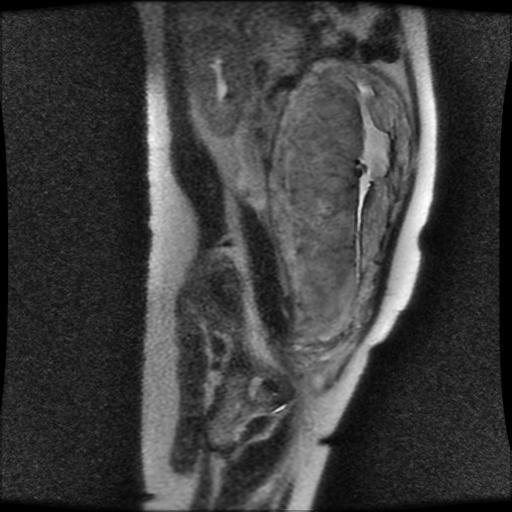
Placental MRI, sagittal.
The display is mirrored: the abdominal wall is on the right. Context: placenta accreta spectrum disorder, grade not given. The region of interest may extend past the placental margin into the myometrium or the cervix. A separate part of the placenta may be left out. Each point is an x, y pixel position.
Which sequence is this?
Single-shot fast spin echo.
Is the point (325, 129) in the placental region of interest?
Yes, it lies within the region.
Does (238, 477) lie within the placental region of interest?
No, it is outside.
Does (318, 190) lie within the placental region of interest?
Yes.